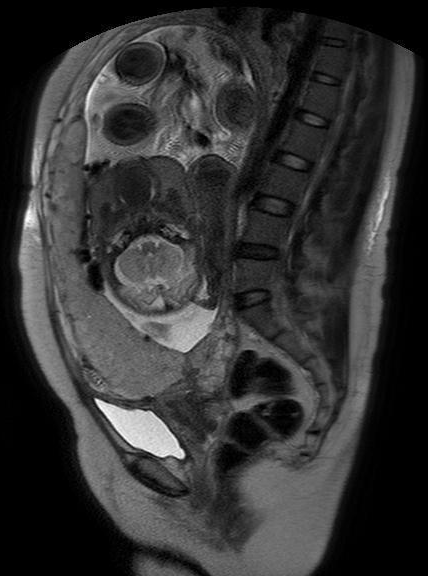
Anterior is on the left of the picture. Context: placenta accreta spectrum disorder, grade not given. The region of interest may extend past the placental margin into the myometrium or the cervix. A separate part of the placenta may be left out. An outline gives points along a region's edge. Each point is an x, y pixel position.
Sagittal MRI of a pregnant patient, single-shot TSE.
From top to bottom the placental region of interest covers roughly 60% of the picture. It is at most about 20% as thick as it is long.
Placental region of interest: outline 63,104 77,104 86,124 80,248 87,278 134,331 182,355 205,341 226,312 230,365 213,394 230,397 211,443 144,400 104,397 78,373 60,326 42,212 41,167.